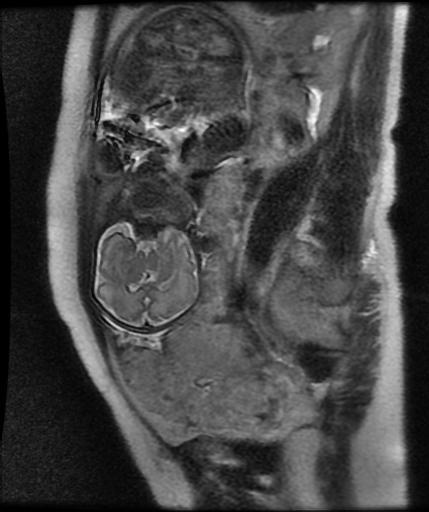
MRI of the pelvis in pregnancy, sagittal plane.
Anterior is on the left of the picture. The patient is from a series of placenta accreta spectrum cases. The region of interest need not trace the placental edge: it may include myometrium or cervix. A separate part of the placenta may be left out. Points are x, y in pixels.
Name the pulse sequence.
Single-shot turbo spin echo.
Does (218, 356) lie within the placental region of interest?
Yes, it is inside.
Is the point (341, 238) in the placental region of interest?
No.